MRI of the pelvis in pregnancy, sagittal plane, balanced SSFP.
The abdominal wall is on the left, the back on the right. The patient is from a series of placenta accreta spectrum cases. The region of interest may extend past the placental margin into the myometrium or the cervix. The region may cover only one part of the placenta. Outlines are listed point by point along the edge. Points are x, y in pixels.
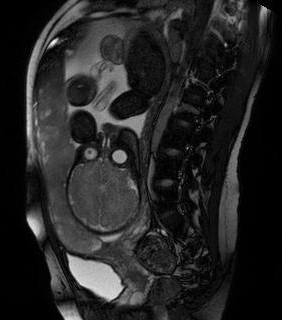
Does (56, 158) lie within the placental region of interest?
Yes, it is inside.
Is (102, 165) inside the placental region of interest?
No, it lies outside the region.
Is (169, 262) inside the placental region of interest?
No, it lies outside the region.
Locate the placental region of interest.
Placental region of interest: outline 53,84 61,85 67,137 74,155 64,182 65,206 72,218 97,239 106,243 132,241 137,262 151,276 143,287 128,281 107,259 74,253 62,244 53,228 46,177 38,163 35,124 37,91.